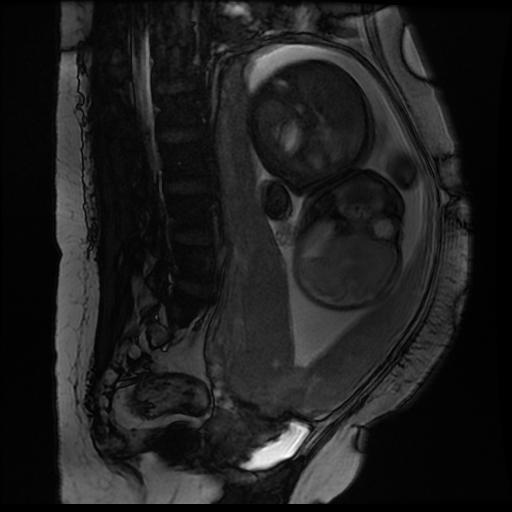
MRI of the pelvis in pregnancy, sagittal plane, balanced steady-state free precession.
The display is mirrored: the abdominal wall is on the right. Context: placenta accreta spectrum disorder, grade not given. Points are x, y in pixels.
Maternal vertebral body: (190, 161) and (185, 260).
Fetal brain: (336, 278).
Cervix: (224, 445).
Subcutaneous fat: (93, 480).